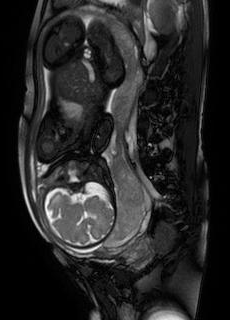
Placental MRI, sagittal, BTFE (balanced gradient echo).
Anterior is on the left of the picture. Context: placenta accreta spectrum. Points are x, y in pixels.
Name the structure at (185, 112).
Paraspinal muscle.
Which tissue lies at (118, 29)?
Placenta.
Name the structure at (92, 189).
Amniotic fluid.
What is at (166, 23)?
Maternal kidney.
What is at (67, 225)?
Fetal brain.